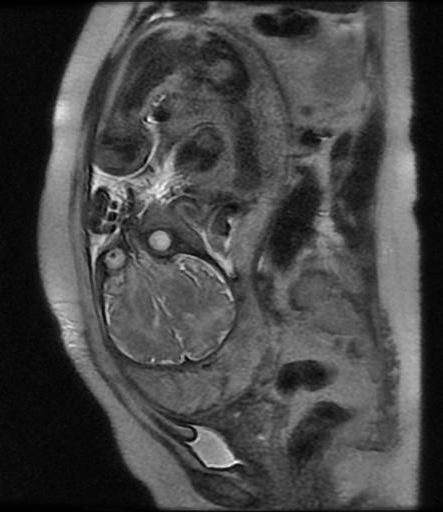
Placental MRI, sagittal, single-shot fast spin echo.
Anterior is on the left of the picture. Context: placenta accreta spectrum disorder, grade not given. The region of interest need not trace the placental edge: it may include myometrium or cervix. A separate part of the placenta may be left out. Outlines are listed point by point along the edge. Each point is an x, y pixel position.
- The placenta accreta region of interest is at most about 15% as thick as it is long.
Position of the placenta accreta region of interest: outline 218,31 233,32 262,53 283,104 286,173 260,247 257,279 268,316 279,326 278,364 270,386 259,395 280,405 285,419 269,438 238,436 197,424 151,402 122,365 161,370 206,363 229,345 240,320 229,252 255,206 263,176 252,119 256,87 238,51.